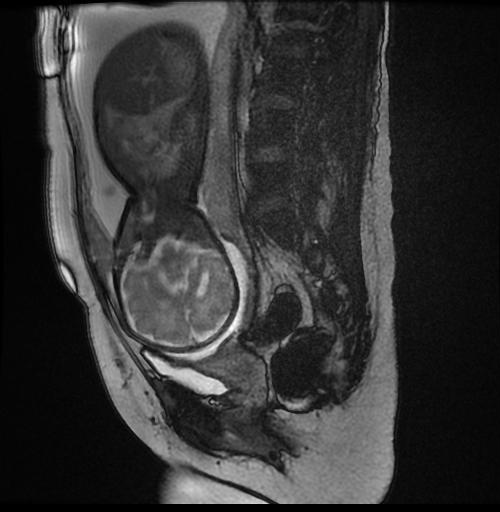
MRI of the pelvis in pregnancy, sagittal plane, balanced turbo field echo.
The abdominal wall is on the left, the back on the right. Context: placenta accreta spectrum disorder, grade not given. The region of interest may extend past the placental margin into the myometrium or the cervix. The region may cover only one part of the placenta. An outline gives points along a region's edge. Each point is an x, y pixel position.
- The placenta accreta region of interest fills about 3% of the picture.
- From top to bottom the region covers roughly 75% of the picture.
Position of the placenta accreta region of interest: outline 242,8 245,16 233,107 233,201 253,256 257,280 253,314 243,331 242,342 264,362 267,392 243,390 187,362 213,356 243,323 248,302 249,259 240,245 220,233 209,213 204,194 211,143 212,58 231,13.